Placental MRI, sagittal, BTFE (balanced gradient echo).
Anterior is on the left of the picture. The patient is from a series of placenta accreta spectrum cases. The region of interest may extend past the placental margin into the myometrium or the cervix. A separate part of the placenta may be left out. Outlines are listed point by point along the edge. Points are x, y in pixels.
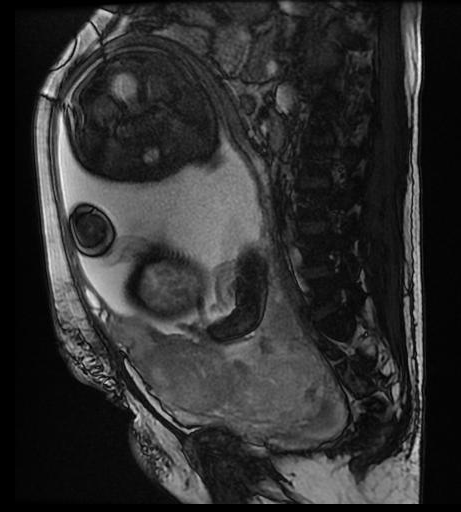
- At its thickest the placental region of interest measures about 40% of its long extent.
Placental region of interest: outline 269,229 282,291 344,400 342,428 321,443 259,442 223,421 185,424 153,395 106,322 114,314 135,318 220,352 254,342 268,305.